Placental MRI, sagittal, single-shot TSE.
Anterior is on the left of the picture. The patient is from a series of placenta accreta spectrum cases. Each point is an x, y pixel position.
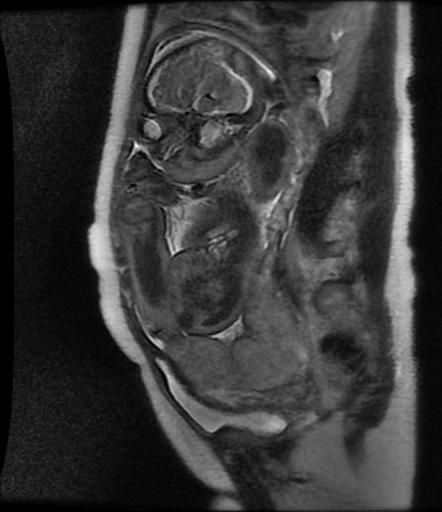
Paraspinal muscle: (371, 105).
Fetal face or neck: (222, 172).
Placenta: (195, 363).
Gluteal muscle: (369, 414).
Subcutaneous fat: (387, 464).
Pubic bone: (247, 466).